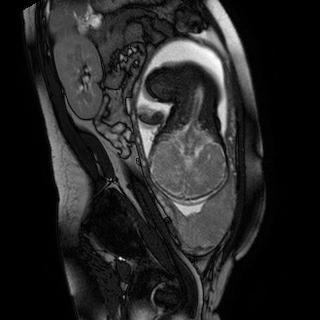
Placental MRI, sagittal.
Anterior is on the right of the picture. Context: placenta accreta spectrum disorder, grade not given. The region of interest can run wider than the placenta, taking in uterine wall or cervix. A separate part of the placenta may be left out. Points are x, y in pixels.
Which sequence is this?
Balanced SSFP.
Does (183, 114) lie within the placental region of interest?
No, it lies outside the region.
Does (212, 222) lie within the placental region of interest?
Yes, it is inside.
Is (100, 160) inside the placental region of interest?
No, it lies outside the region.